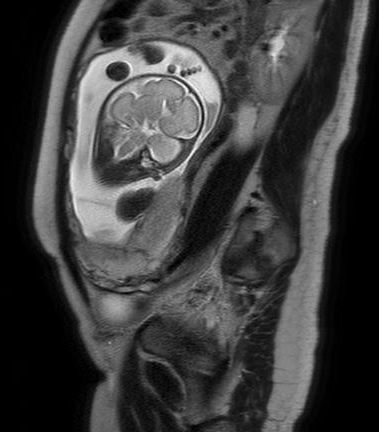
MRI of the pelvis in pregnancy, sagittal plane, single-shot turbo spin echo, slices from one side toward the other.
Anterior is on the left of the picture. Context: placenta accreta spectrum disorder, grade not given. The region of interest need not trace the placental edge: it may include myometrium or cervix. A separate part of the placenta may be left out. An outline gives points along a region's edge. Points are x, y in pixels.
Image 1: region of interest for placenta accreta, outline 174,180 191,180 191,183 181,228 159,286 150,292 130,293 97,287 73,251 71,233 85,242 122,248 157,190.
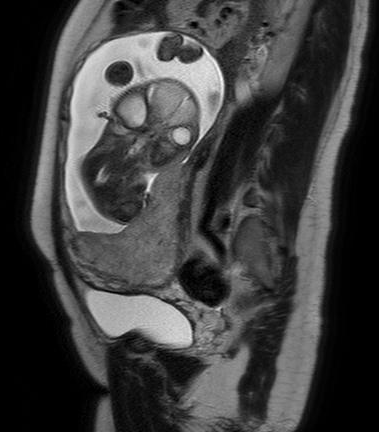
Image 2: region of interest, outline 178,166 195,170 187,246 167,287 131,295 83,280 63,253 65,237 122,231 145,206 153,181.
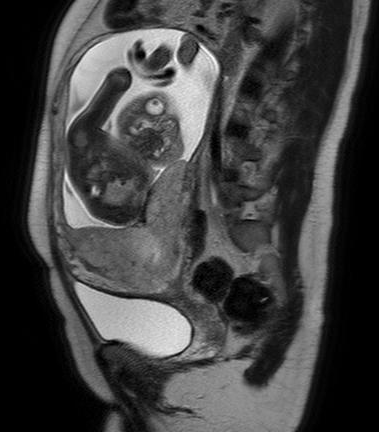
Image 3: region of interest, outline 179,161 197,164 188,280 223,314 220,331 206,336 173,306 103,292 79,281 54,246 55,196 70,228 135,229 143,221 149,188.
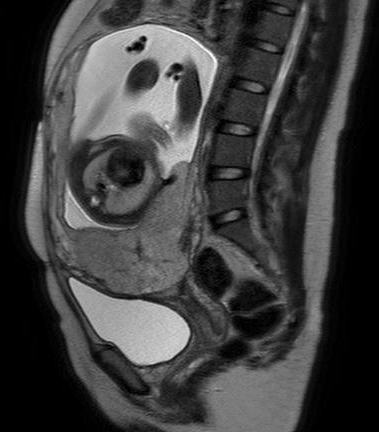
Image 4: region of interest, outline 72,80 75,96 63,175 68,224 135,228 166,174 184,161 199,161 200,226 191,281 218,305 220,337 196,338 193,328 166,305 118,297 79,281 59,256 51,216 50,123 56,86.
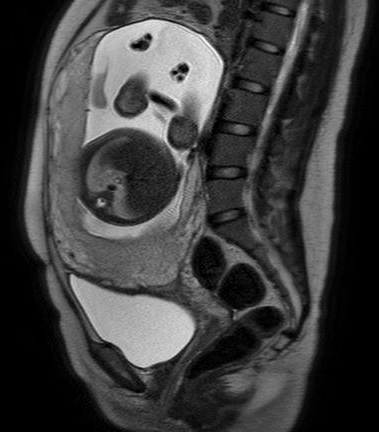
Image 5: region of interest, outline 97,36 73,175 76,224 93,237 118,241 161,233 174,229 201,194 203,230 190,255 190,273 202,294 199,303 170,291 100,281 60,258 46,199 50,95 72,47.
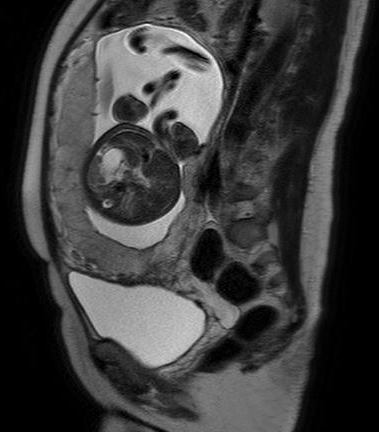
Image 6: region of interest, outline 90,49 93,118 81,164 85,214 106,238 147,249 167,238 189,200 200,208 177,287 120,283 74,271 61,256 47,176 50,104 68,61.
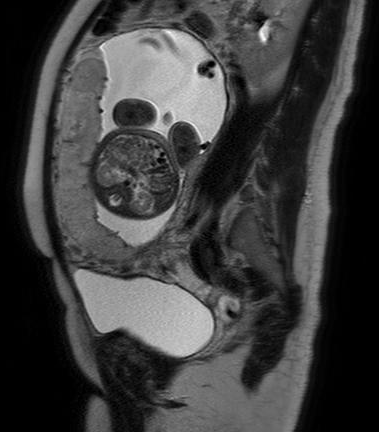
Image 7: region of interest, outline 88,48 98,48 105,67 105,85 99,94 100,127 89,157 87,179 95,221 135,248 152,243 172,220 184,183 203,151 194,179 186,253 176,268 146,274 82,268 69,256 59,232 51,188 57,100 66,64.
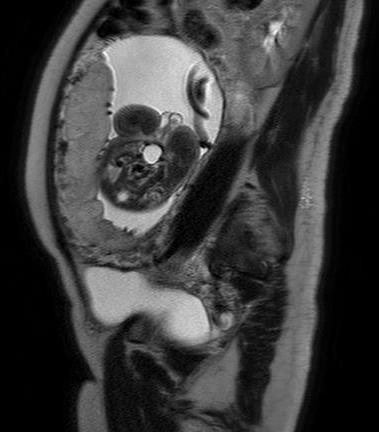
Image 8: region of interest, outline 92,51 111,75 106,141 93,163 93,199 102,220 114,229 130,237 162,234 139,267 113,267 82,256 55,198 57,111 76,62.
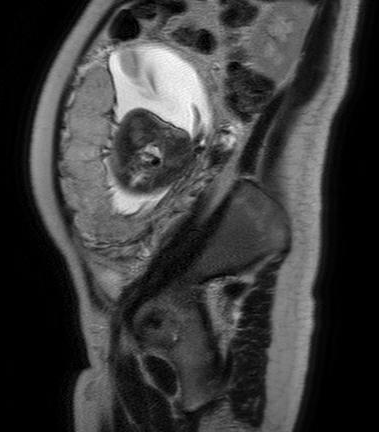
Image 9: region of interest, outline 107,62 112,101 106,113 108,137 98,158 103,166 108,207 113,214 148,215 144,247 127,255 97,252 82,239 68,211 59,173 68,92 88,71 102,68.
The region is largest on image 4.